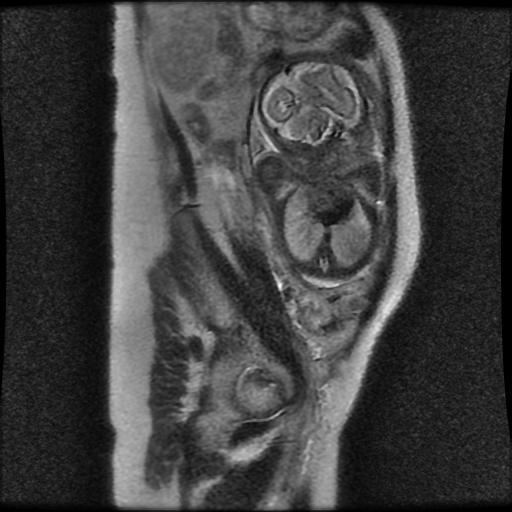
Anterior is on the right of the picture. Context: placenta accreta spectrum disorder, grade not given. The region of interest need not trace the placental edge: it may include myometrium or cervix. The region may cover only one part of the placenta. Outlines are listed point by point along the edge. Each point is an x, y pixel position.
Sagittal MRI of a pregnant patient, single-shot turbo spin echo.
Position of the region of interest for placenta accreta: outline (262, 221) (268, 259) (299, 322) (324, 331) (342, 326) (365, 308) (374, 267) (366, 276) (332, 287) (306, 282) (290, 269).
The region takes up about 2% of the picture's area. At its thickest the region measures about 30% of its long extent.